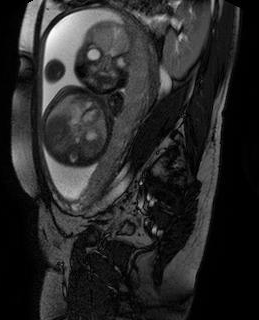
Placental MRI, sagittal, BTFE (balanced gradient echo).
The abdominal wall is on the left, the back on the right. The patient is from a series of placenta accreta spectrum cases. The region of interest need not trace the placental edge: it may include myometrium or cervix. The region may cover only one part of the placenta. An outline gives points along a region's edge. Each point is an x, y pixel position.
The region of interest for placenta accreta fills about 5% of the picture.
Region of interest for placenta accreta: outline 128,14 142,27 154,55 157,84 152,107 139,125 132,146 106,194 92,208 75,214 71,212 72,207 88,189 101,160 111,149 116,122 126,109 131,76 130,59 135,47.